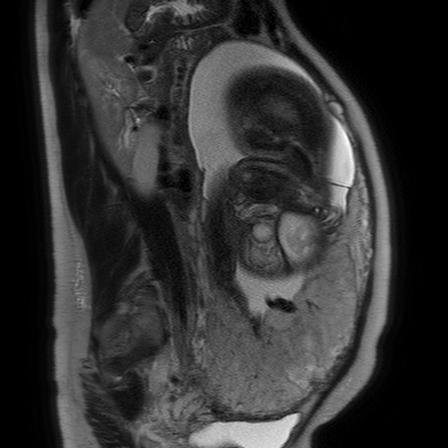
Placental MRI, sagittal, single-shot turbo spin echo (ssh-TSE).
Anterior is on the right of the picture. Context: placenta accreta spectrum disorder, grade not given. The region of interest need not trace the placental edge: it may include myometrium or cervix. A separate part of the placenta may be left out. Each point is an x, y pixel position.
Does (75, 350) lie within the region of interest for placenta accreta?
No.
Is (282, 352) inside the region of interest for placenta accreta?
Yes, it is inside.
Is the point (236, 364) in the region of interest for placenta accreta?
Yes, it is inside.